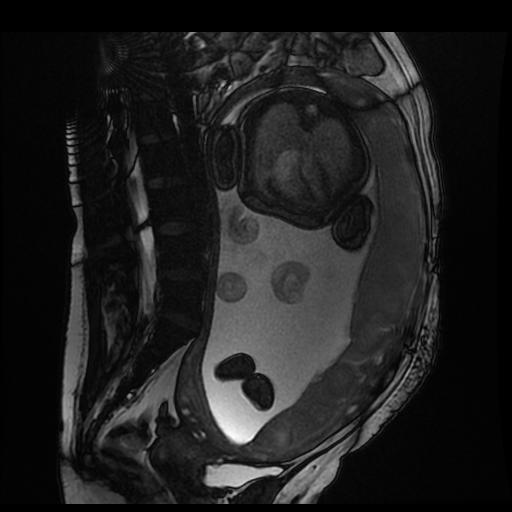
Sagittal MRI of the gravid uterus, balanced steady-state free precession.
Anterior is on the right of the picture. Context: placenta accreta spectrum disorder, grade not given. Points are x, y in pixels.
Fetal trunk: (328, 143).
Maternal vertebral body: (184, 193) and (182, 296).
Amniotic fluid: (275, 244), (258, 300) and (236, 417).
Placenta: (379, 262).